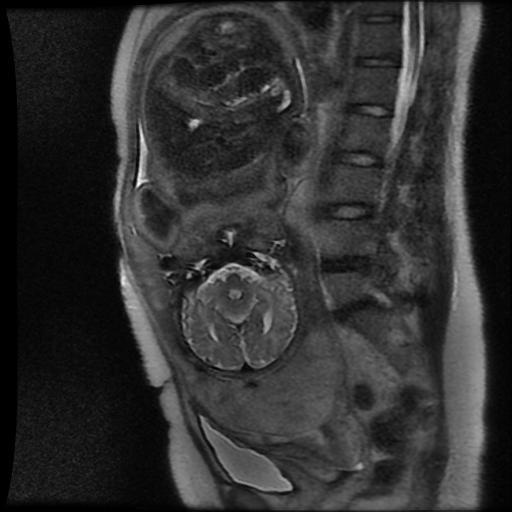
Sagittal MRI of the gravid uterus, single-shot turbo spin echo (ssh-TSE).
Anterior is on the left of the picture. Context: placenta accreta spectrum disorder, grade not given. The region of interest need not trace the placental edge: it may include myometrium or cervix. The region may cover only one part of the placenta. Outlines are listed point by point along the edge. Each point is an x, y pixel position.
The placenta accreta region of interest fills about 7% of the picture. It spans about 50% of the picture's height.
{"placenta accreta region of interest": "outline 128,229 156,260 185,360 232,383 258,382 269,376 298,344 304,311 294,261 296,238 305,245 316,265 327,315 344,355 351,414 357,425 357,461 340,464 334,473 322,478 232,436 195,406 129,263"}